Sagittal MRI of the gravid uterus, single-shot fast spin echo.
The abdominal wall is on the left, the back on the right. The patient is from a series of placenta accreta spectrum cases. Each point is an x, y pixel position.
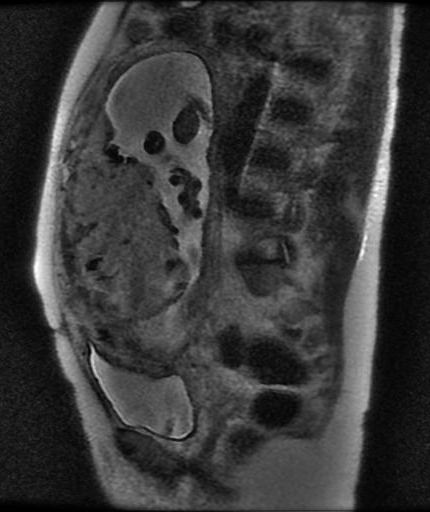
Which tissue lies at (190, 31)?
Maternal bowel.
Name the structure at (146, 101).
Amniotic fluid.
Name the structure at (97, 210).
Placenta.
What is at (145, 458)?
Pubic bone.
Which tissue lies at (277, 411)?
Rectum or sigmoid colon.